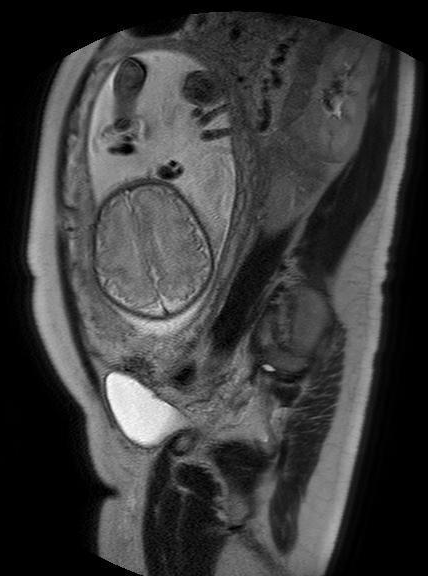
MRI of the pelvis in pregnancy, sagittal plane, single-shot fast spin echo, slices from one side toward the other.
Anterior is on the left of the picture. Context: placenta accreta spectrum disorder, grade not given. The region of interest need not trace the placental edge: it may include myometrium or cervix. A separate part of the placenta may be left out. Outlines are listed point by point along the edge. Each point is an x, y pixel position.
Image 1: region of interest for placenta accreta, outline (72, 132) (85, 156) (90, 196) (87, 271) (106, 305) (147, 336) (172, 334) (192, 321) (211, 320) (173, 370) (143, 375) (119, 367) (88, 338) (71, 271) (63, 198) (65, 150).
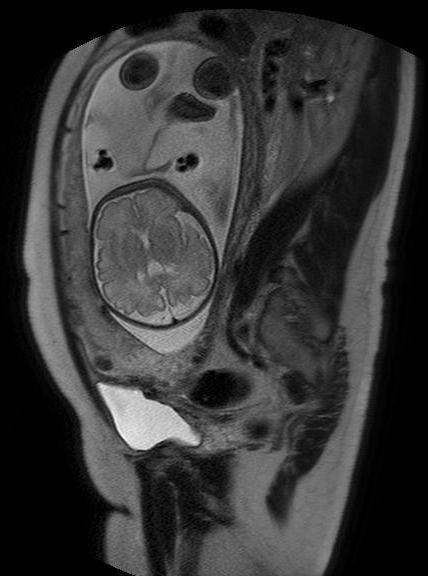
Image 2: region of interest, outline (73, 106) (81, 109) (80, 157) (86, 193) (83, 233) (96, 294) (123, 330) (165, 356) (197, 343) (211, 327) (194, 373) (168, 388) (115, 382) (106, 376) (90, 364) (70, 322) (54, 239) (54, 219) (63, 132).
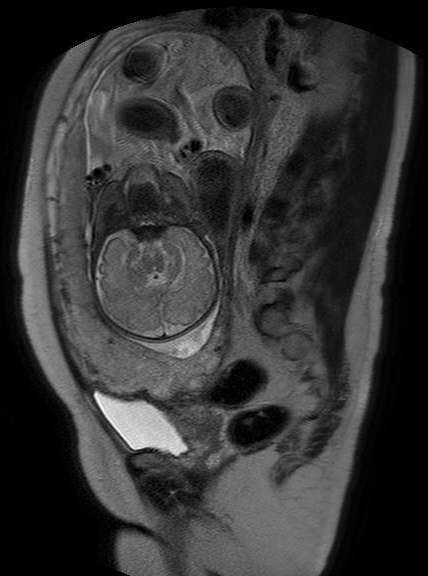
Image 3: region of interest, outline (68, 110) (82, 115) (85, 276) (98, 313) (119, 335) (186, 359) (226, 319) (222, 357) (206, 391) (176, 403) (112, 396) (78, 367) (61, 326) (45, 212) (45, 160).
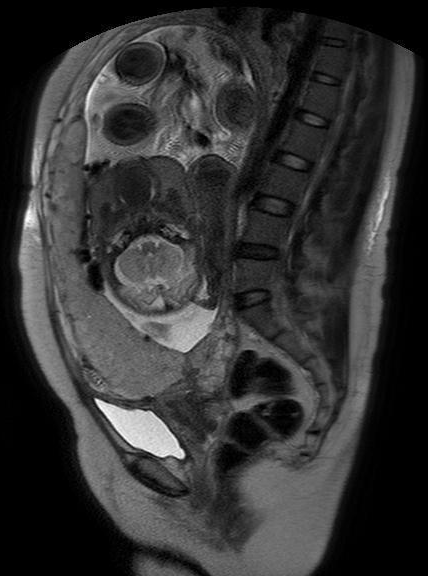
Image 4: region of interest, outline (63, 104) (77, 104) (86, 124) (80, 248) (87, 278) (134, 331) (182, 355) (205, 341) (226, 312) (230, 365) (213, 394) (230, 397) (211, 443) (144, 400) (104, 397) (78, 373) (60, 326) (42, 212) (41, 167).
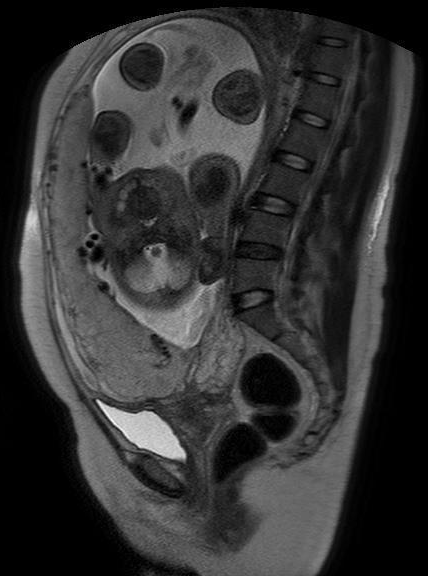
Image 5: region of interest, outline (75, 87) (85, 87) (92, 102) (82, 160) (86, 215) (78, 240) (81, 262) (94, 283) (139, 326) (181, 350) (193, 352) (203, 341) (227, 292) (243, 331) (243, 348) (227, 391) (203, 403) (230, 404) (230, 409) (203, 444) (155, 406) (111, 401) (88, 388) (64, 343) (43, 227) (42, 188) (56, 123).
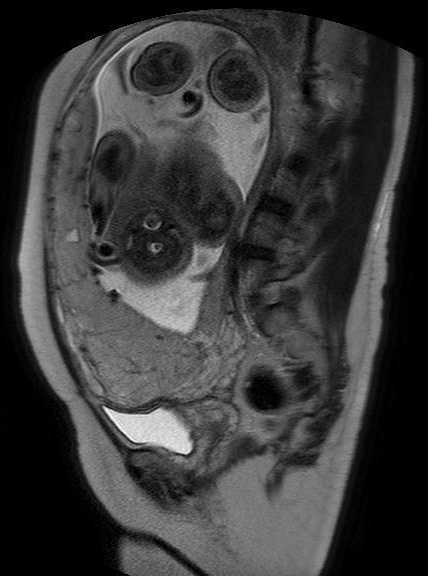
Image 6: region of interest, outline (76, 86) (90, 94) (95, 122) (82, 192) (87, 260) (105, 290) (147, 322) (189, 335) (230, 242) (244, 352) (226, 393) (186, 405) (114, 407) (90, 389) (66, 348) (52, 311) (45, 207) (61, 113).
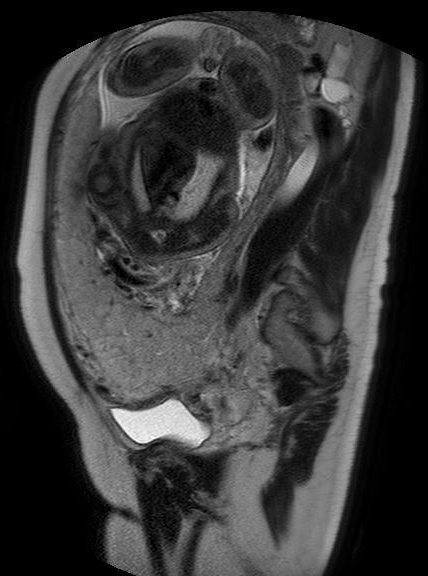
Image 7: region of interest, outline (86, 75) (95, 75) (96, 128) (82, 201) (97, 261) (114, 285) (151, 312) (181, 311) (249, 213) (228, 287) (221, 359) (192, 394) (174, 391) (141, 406) (120, 402) (97, 388) (71, 351) (53, 290) (51, 167) (60, 119).
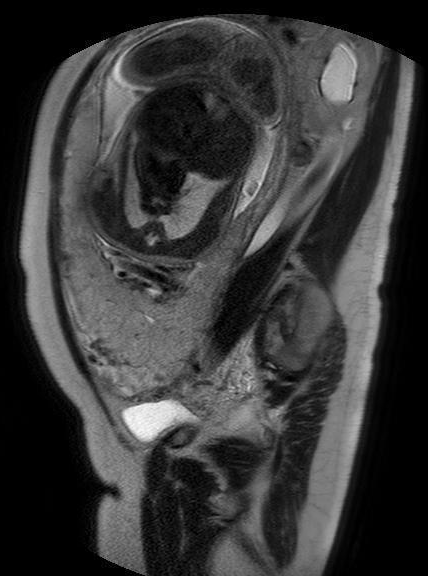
Image 8: region of interest, outline (99, 73) (99, 137) (81, 203) (113, 277) (154, 303) (174, 299) (238, 219) (251, 209) (261, 215) (193, 365) (166, 396) (128, 399) (97, 373) (69, 329) (57, 215) (63, 152) (83, 86).
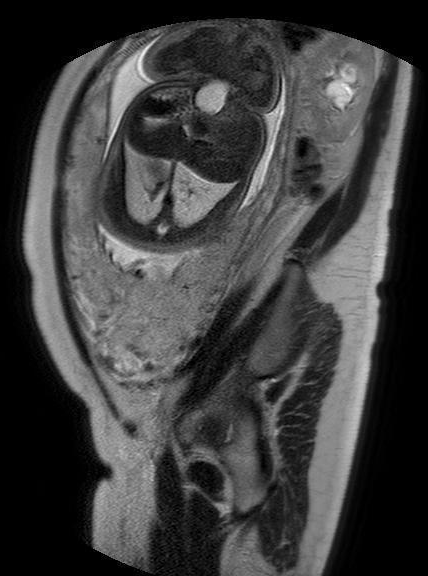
Image 9: region of interest, outline (109, 69) (94, 200) (116, 269) (168, 282) (190, 258) (216, 246) (261, 193) (273, 194) (208, 325) (176, 369) (147, 385) (101, 362) (71, 295) (61, 228) (59, 192) (74, 122) (90, 81).
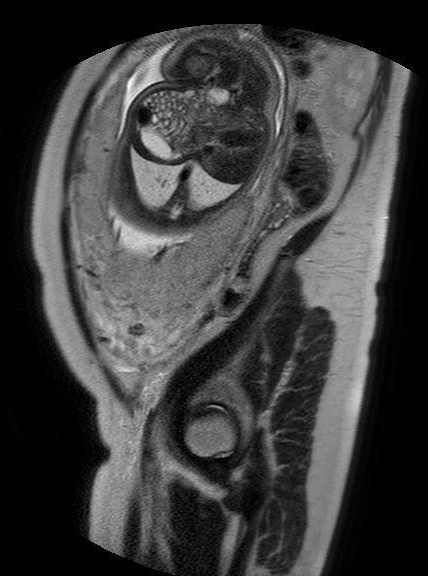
Image 10: region of interest, outline (122, 70) (104, 212) (134, 254) (162, 258) (276, 170) (262, 222) (211, 311) (168, 359) (143, 364) (92, 328) (69, 254) (71, 162) (100, 87).
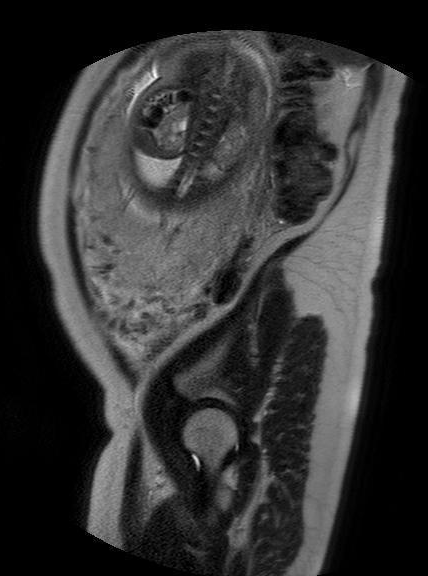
Image 11: region of interest, outline (123, 74) (132, 77) (119, 107) (117, 176) (133, 215) (155, 226) (193, 217) (264, 159) (247, 212) (189, 318) (154, 340) (103, 322) (75, 247) (72, 177) (84, 130) (102, 91).